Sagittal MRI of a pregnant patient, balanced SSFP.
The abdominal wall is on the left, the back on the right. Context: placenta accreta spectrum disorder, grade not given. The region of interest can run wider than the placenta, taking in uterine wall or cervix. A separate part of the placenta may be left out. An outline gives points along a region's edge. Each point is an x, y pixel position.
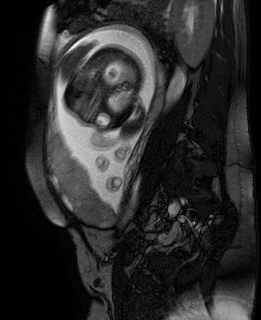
Position of the region of interest for placenta accreta: outline 58,133 69,155 84,170 88,187 114,216 113,225 88,225 59,198 46,164 49,140.
Measurements: The region is at most about 30% as thick as it is long. It fills about 3% of the picture.